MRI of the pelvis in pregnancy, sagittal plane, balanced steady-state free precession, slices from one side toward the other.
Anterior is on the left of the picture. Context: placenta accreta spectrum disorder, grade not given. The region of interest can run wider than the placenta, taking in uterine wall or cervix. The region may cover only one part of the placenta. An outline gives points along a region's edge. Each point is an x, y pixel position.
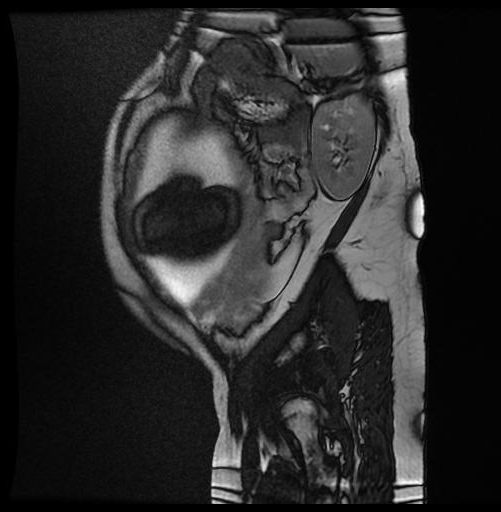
Image 1: placental region of interest, outline 230,146 252,159 262,185 272,274 260,300 264,317 229,334 190,313 203,286 229,260 247,209.
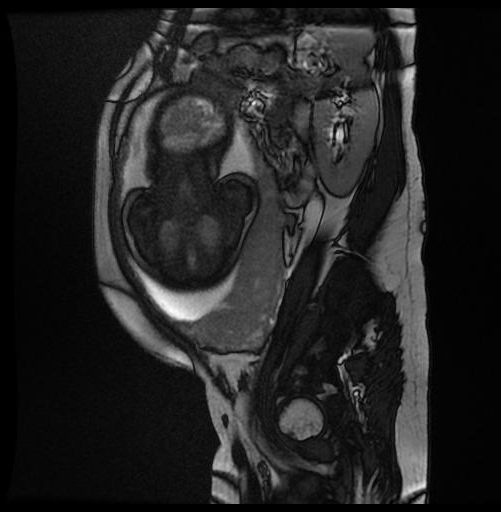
Image 2: region of interest, outline 260,150 274,172 280,199 283,288 260,355 236,350 217,355 187,340 174,323 188,323 211,312 237,279 262,200.
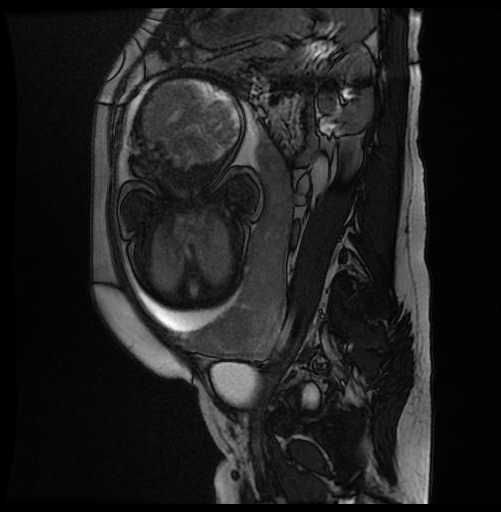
Image 3: region of interest, outline 266,129 294,185 283,328 267,356 225,361 190,348 174,333 206,324 236,295 265,203 257,148.
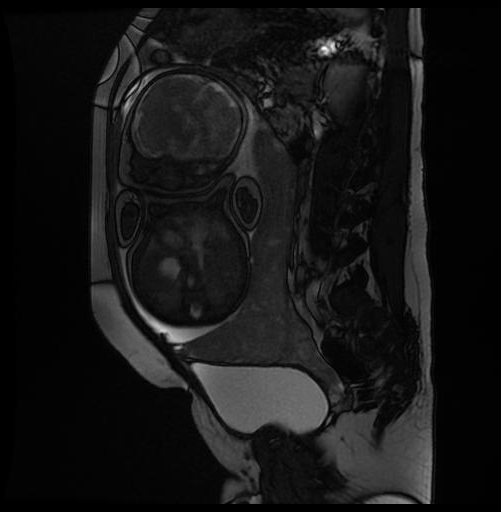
Image 4: region of interest, outline 266,120 293,160 288,279 314,344 337,378 330,387 298,368 218,364 179,351 227,321 245,299 252,241 264,211 254,137.
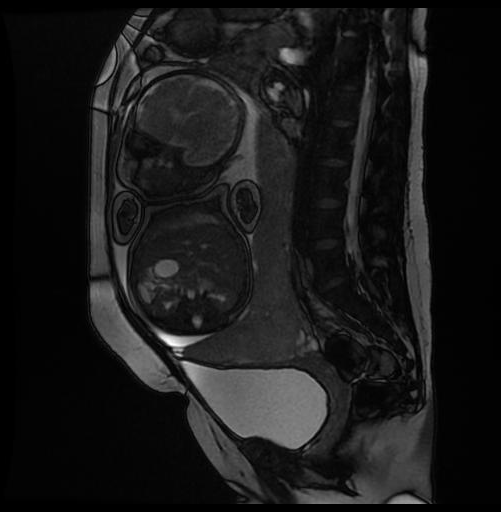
Image 5: region of interest, outline 265,113 294,152 299,177 294,212 298,300 319,348 348,386 340,399 329,398 321,385 294,368 219,366 189,360 183,350 186,344 230,325 250,307 258,265 254,240 262,215 258,146.
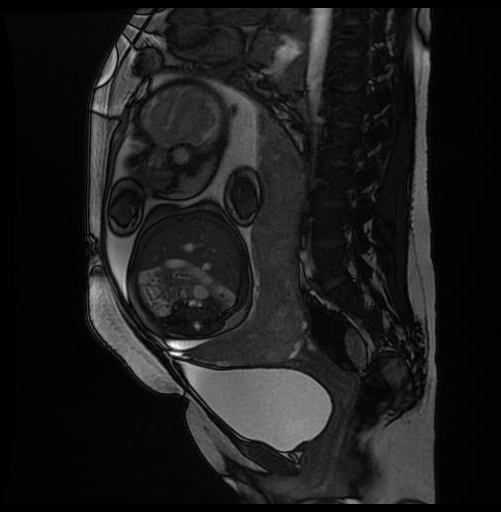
Image 6: region of interest, outline 262,109 290,138 301,170 303,193 296,228 299,301 314,343 353,377 351,395 341,402 304,371 216,367 187,360 183,352 237,329 255,312 260,298 251,233 263,203 264,180 258,163.
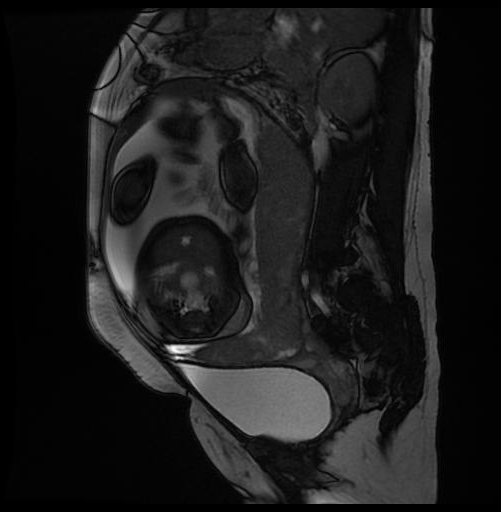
Image 7: region of interest, outline 265,113 305,152 312,173 303,310 311,332 342,359 358,382 334,404 321,378 294,367 194,361 197,349 214,339 245,334 260,318 260,259 253,210 260,175 258,121.
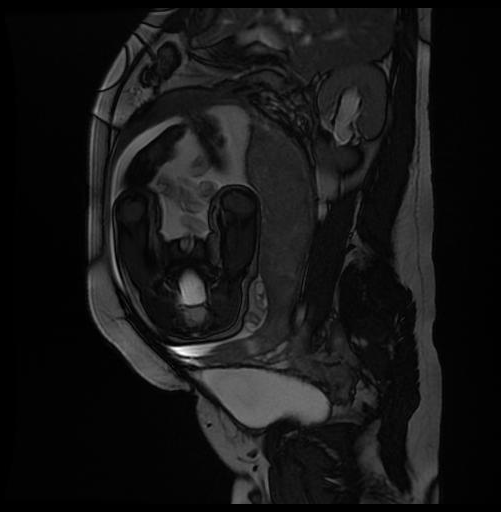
Image 8: region of interest, outline 258,108 277,120 300,145 310,167 314,212 303,301 304,352 310,356 331,353 346,367 345,392 330,399 315,386 283,373 257,367 208,366 198,358 210,348 231,345 254,333 270,310 262,271 267,213 261,192 247,171.
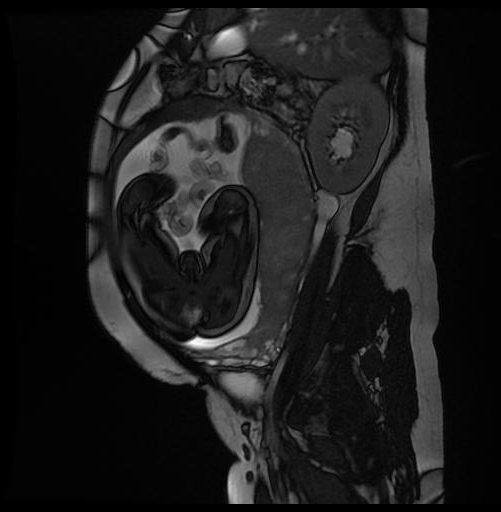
Image 9: region of interest, outline 253,106 275,117 300,148 314,192 314,239 285,332 268,361 251,367 209,366 195,353 233,341 250,330 259,303 263,220 255,193 241,175 253,126.
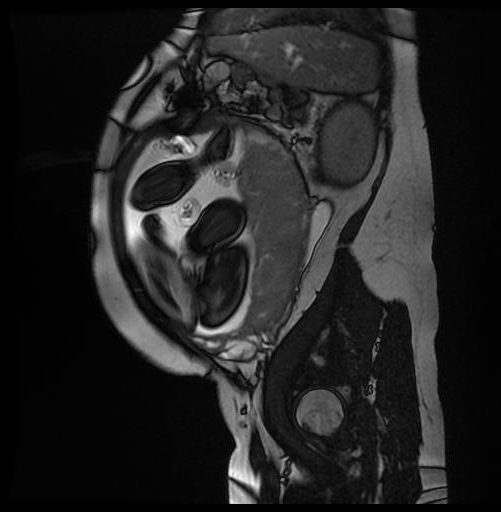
Image 10: region of interest, outline 255,125 276,135 300,165 309,238 295,303 275,338 245,359 221,357 202,341 229,337 248,309 255,255 238,168 246,133.